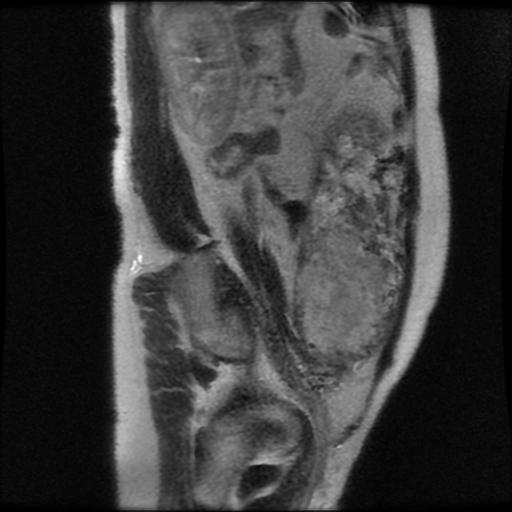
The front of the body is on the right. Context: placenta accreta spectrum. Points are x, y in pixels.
MRI of the pelvis in pregnancy, sagittal plane, single-shot turbo spin echo (ssh-TSE).
Position of the maternal kidney: (193, 133).
Position of the subcutaneous fat: (141, 255).
Position of the iliopsoas muscle: (260, 268).